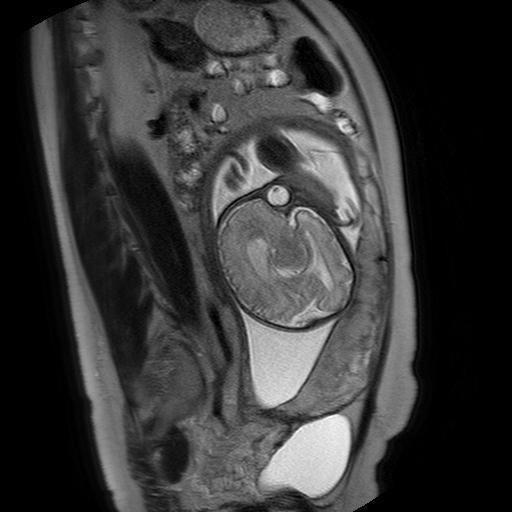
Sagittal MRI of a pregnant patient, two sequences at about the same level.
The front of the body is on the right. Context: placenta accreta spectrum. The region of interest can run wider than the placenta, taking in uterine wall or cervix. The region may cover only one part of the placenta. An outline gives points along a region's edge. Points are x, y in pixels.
Image 1, single-shot turbo spin echo (ssh-TSE): placenta accreta region of interest, outline (368, 209) (356, 254) (360, 280) (353, 305) (337, 323) (292, 399) (261, 415) (288, 421) (321, 417) (347, 404) (370, 383) (384, 339) (388, 272) (385, 233).
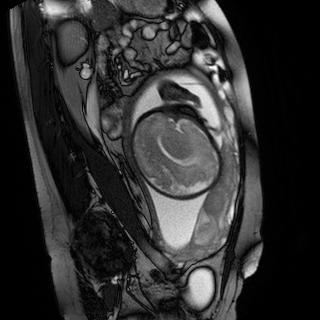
Image 2, balanced turbo field echo: region of interest, outline (226, 138) (222, 176) (202, 207) (189, 243) (180, 250) (165, 242) (164, 254) (169, 261) (203, 259) (227, 240) (239, 185) (239, 158) (236, 147).